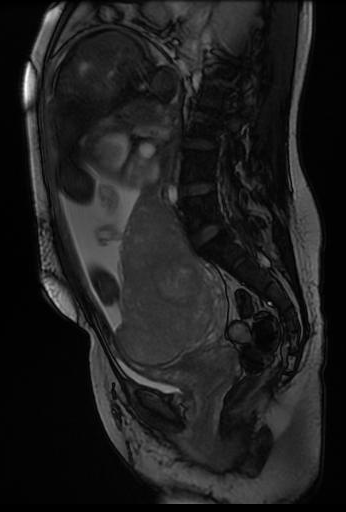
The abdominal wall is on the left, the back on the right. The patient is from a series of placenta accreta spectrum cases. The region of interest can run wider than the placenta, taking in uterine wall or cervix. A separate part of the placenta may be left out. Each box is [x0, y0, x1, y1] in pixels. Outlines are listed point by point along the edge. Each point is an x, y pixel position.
Sagittal MRI of a pregnant patient, two sequences at about the same level.
Image 1, BTFE (balanced gradient echo): placenta accreta region of interest, box [115, 179, 239, 396].
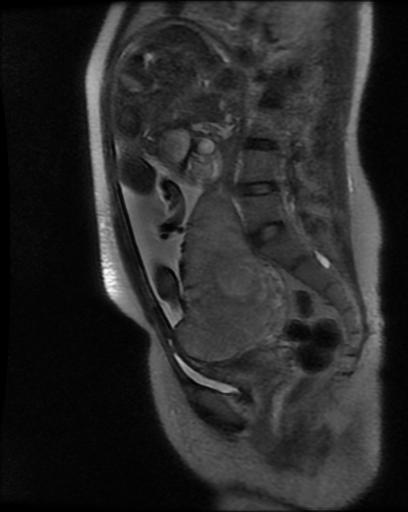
Image 2, single-shot fast spin echo: region of interest, outline 233,166 229,191 237,215 263,262 279,272 285,296 287,317 268,351 289,348 298,364 290,385 276,392 190,367 173,338 186,301 181,260 189,220 198,200.